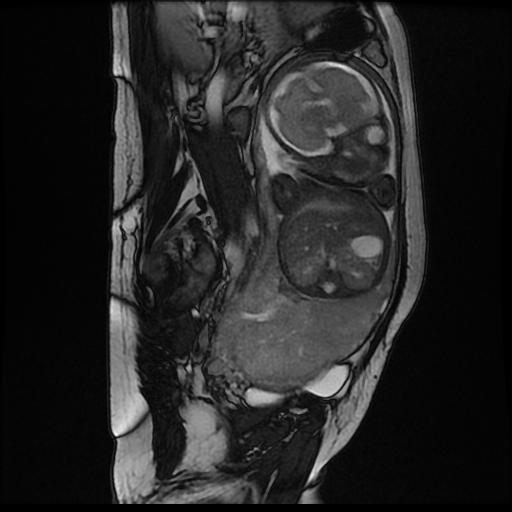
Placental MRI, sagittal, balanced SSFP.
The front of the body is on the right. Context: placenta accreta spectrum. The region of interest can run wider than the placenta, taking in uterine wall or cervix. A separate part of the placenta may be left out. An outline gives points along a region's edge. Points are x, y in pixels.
- The placenta accreta region of interest spans about 50% of the picture's height.
- It fills about 6% of the picture.
Placenta accreta region of interest: outline 260,145 254,157 261,236 248,280 229,301 212,335 210,366 213,375 230,389 240,392 251,385 281,393 318,381 364,341 389,300 399,251 398,230 397,224 380,286 353,298 307,299 283,280 270,179.